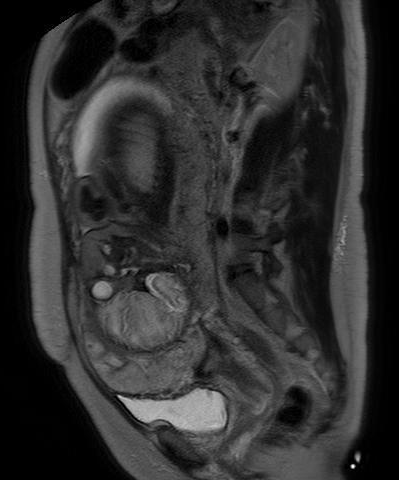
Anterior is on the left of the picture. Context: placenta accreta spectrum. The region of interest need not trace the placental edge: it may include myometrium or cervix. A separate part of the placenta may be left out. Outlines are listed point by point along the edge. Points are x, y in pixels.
Sagittal MRI of the gravid uterus, single-shot turbo spin echo.
The region of interest for placenta accreta spans about 65% of the picture's height.
Position of the region of interest for placenta accreta: outline (178, 95) (205, 117) (210, 133) (215, 161) (211, 234) (219, 298) (233, 335) (268, 372) (266, 393) (255, 399) (226, 397) (214, 389) (199, 387) (165, 399) (123, 395) (101, 380) (86, 354) (76, 287) (94, 334) (128, 362) (140, 363) (173, 348) (195, 319) (197, 288) (173, 232) (180, 213) (182, 161).